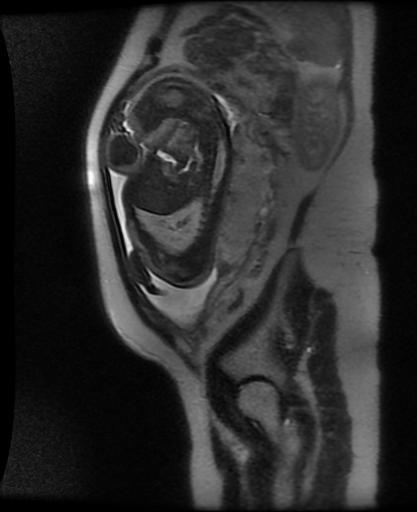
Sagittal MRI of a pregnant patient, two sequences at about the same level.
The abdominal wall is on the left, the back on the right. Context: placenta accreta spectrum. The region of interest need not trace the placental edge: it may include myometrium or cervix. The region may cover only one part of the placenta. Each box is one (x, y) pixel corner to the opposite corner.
Image 1, single-shot turbo spin echo: region of interest for placenta accreta, box (215, 110) to (275, 277).
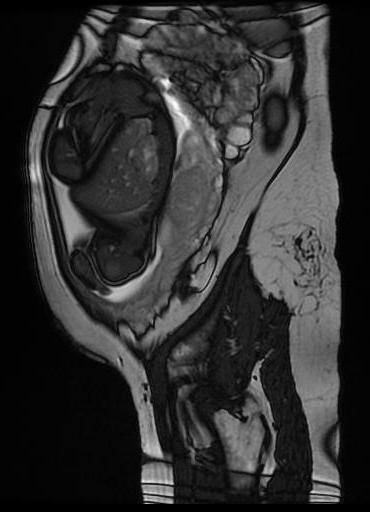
Image 2, balanced steady-state free precession: region of interest, box (159, 118) to (221, 265).